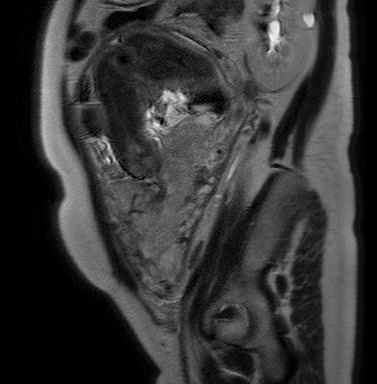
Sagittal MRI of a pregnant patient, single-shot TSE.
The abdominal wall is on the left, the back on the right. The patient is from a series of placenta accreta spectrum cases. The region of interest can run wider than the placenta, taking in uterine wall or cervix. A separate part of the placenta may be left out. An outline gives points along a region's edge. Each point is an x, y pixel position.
The region of interest for placenta accreta fills about 9% of the picture.
Position of the region of interest for placenta accreta: outline 190,120 228,132 231,143 185,251 183,278 173,295 162,295 141,283 122,256 104,214 94,164 99,161 128,180 155,179 163,166 166,137.